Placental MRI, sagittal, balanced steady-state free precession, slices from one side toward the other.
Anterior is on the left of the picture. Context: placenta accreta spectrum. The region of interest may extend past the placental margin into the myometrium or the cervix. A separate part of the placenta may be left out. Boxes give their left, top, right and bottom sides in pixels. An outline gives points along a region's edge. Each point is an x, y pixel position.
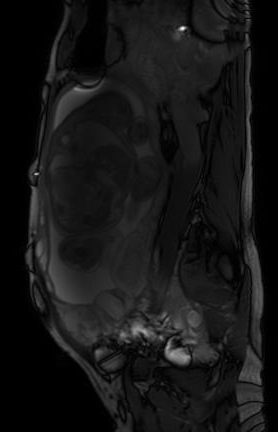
Image 1: placenta accreta region of interest, outline (144, 225) (157, 226) (149, 276) (149, 307) (130, 315) (113, 334) (82, 345) (64, 328) (50, 299) (83, 306) (92, 304) (101, 293) (115, 290) (110, 275) (114, 260) (125, 239).
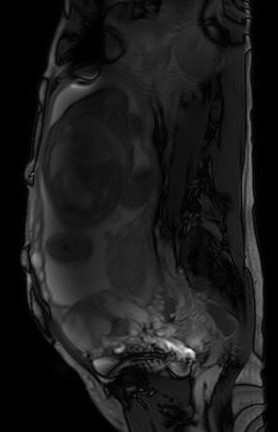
Image 2: region of interest, outline (148, 206) (167, 288) (166, 330) (158, 337) (135, 338) (119, 352) (83, 356) (55, 322) (52, 304) (74, 305) (113, 286) (107, 245) (122, 224).
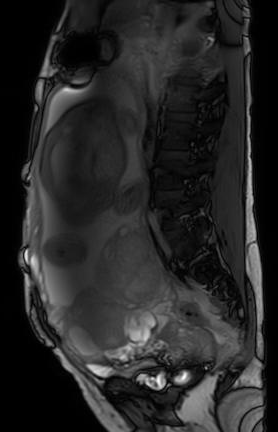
Image 3: region of interest, outline (143, 213) (176, 296) (175, 314) (184, 324) (210, 332) (213, 357) (195, 354) (173, 365) (165, 355) (152, 354) (119, 368) (88, 363) (71, 351) (48, 319) (46, 302) (70, 308) (95, 284) (104, 247) (116, 234) (139, 232).
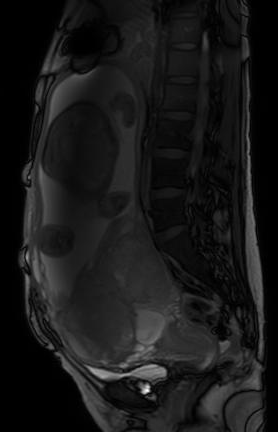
Image 4: region of interest, outline (140, 207) (178, 289) (184, 318) (215, 339) (218, 353) (206, 370) (182, 360) (172, 365) (149, 362) (126, 371) (82, 363) (43, 318) (42, 295) (53, 293) (57, 299) (59, 292) (67, 292) (69, 297) (111, 222).
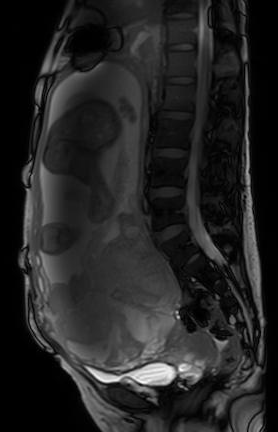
Image 5: region of interest, outline (129, 194) (138, 195) (150, 241) (179, 282) (178, 321) (190, 333) (203, 330) (215, 347) (212, 363) (192, 380) (164, 361) (120, 374) (73, 361) (38, 320) (34, 306) (40, 295) (81, 277) (96, 260) (100, 243) (119, 235) (121, 209) (133, 209).
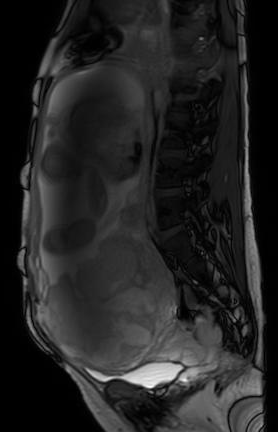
Image 6: region of interest, outline (145, 186) (149, 235) (173, 273) (174, 317) (191, 331) (209, 321) (219, 328) (200, 362) (150, 361) (108, 374) (68, 357) (49, 341) (36, 316) (31, 287) (38, 283) (48, 289) (63, 272) (72, 281) (75, 264) (96, 259) (103, 240) (121, 226) (129, 192).
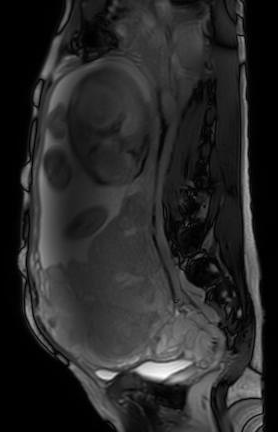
Image 7: region of interest, outline (144, 187) (154, 188) (151, 232) (173, 304) (178, 310) (193, 305) (209, 331) (196, 358) (148, 359) (125, 370) (91, 369) (57, 345) (42, 326) (35, 281) (42, 270) (58, 265) (66, 269) (72, 260) (86, 264) (94, 239) (119, 217) (127, 195).
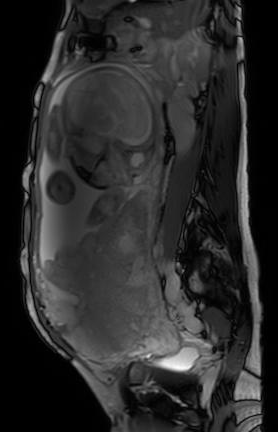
Image 8: region of interest, outline (161, 177) (152, 256) (163, 302) (178, 328) (179, 347) (115, 373) (102, 370) (71, 347) (41, 312) (34, 266) (44, 268) (63, 247) (75, 253) (83, 238) (98, 234).
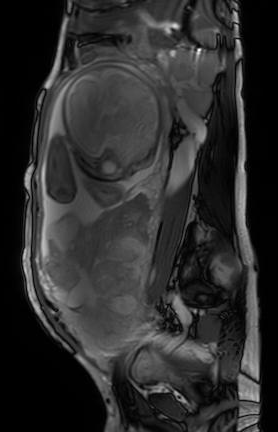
Image 9: region of interest, box left=37, top=177, right=166, bottom=372.
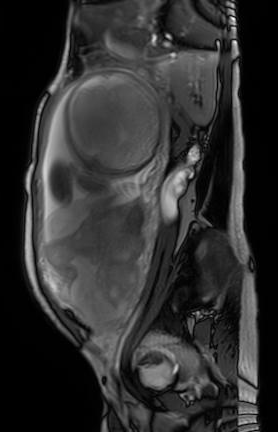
Image 10: region of interest, box left=41, top=179, right=157, bottom=352.
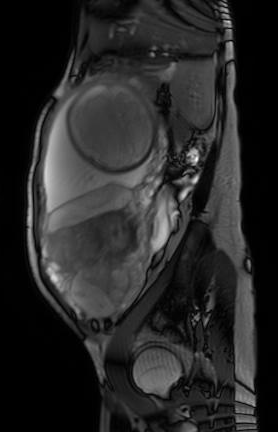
Image 11: region of interest, box left=40, top=184, right=154, bottom=319.
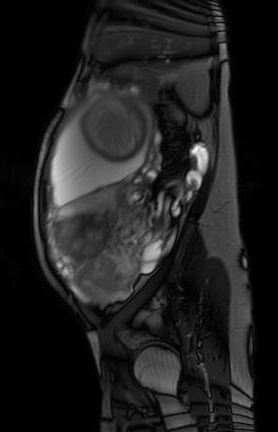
Image 12: region of interest, box left=46, top=184, right=144, bottom=308.